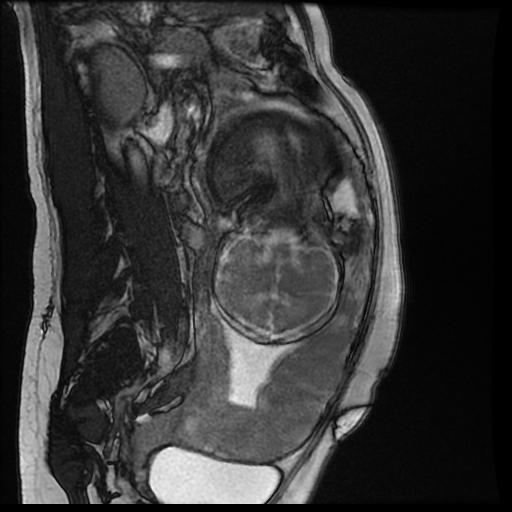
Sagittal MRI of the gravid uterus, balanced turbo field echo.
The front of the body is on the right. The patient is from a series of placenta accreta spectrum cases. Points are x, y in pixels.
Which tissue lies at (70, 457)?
Gluteal muscle.
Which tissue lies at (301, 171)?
Fetal trunk.
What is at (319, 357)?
Placenta.
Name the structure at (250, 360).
Amniotic fluid.
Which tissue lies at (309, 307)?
Fetal brain.